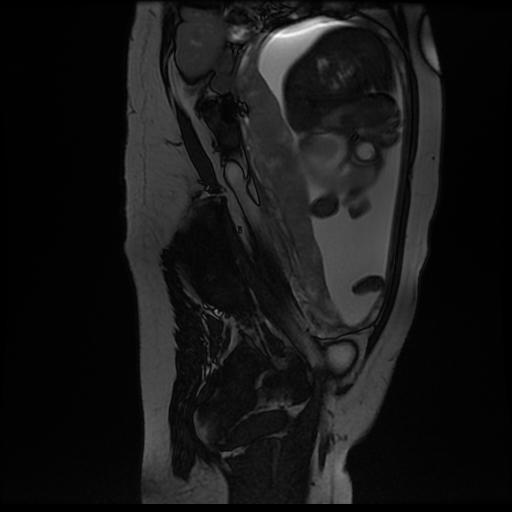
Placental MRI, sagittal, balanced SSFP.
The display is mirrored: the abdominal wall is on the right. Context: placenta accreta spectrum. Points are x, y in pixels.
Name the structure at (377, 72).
Fetal trunk.
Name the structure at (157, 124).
Subcutaneous fat.
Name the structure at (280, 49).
Amniotic fluid.
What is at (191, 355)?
Gluteal muscle.
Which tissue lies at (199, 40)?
Maternal kidney.